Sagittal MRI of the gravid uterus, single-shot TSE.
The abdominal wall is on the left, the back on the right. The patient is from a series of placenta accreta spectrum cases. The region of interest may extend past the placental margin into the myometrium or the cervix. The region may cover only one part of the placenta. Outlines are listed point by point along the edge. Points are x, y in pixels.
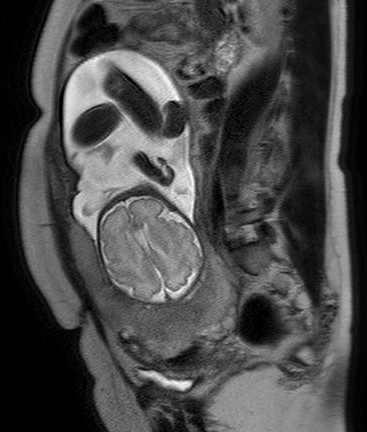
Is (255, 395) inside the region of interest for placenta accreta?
No, it lies outside the region.
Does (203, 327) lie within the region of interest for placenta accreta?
Yes, it is inside.
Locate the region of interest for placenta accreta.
Region of interest for placenta accreta: outline (70, 214) (89, 238) (111, 291) (154, 309) (185, 305) (200, 290) (209, 242) (231, 282) (230, 338) (240, 348) (236, 365) (218, 374) (175, 375) (141, 361) (119, 342) (67, 252) (62, 221).